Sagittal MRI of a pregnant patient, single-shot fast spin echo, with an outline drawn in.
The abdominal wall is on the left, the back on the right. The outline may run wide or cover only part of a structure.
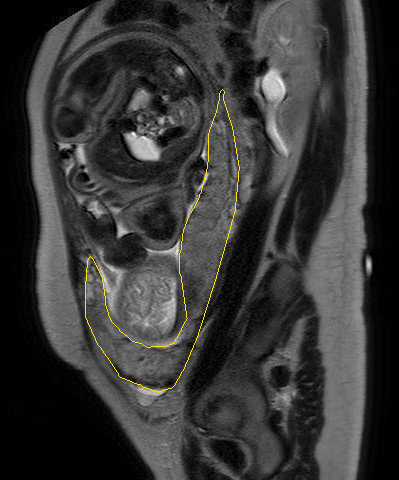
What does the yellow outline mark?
The placenta accreta region of interest. It spans about 60% of the picture's height.